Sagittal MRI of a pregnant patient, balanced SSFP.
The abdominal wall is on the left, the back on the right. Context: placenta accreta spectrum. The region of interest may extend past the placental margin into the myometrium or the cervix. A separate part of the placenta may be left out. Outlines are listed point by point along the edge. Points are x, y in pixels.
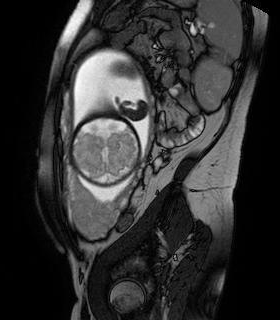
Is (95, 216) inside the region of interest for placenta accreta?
Yes.
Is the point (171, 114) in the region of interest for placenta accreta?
No.
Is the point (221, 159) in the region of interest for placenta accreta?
No, it is outside.
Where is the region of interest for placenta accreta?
Region of interest for placenta accreta: outline (70, 167) (80, 186) (101, 203) (114, 199) (136, 177) (126, 208) (104, 239) (88, 240) (72, 225) (65, 198) (65, 174).